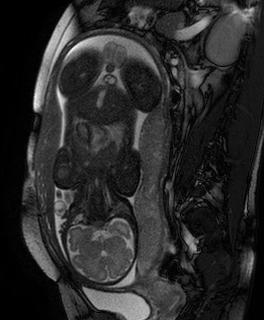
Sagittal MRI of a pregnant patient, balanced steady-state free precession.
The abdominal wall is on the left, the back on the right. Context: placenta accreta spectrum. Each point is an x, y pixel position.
Position of the maternal kidney: (226, 35).
Position of the amniotic fluid: (99, 42).
Position of the fetal limb: (133, 73) and (122, 183).
Position of the placenta: (151, 141).
Position of the fetal trunk: (107, 157).
Position of the fetal face or neck: (96, 211).
Position of the maternal bladder: (122, 301).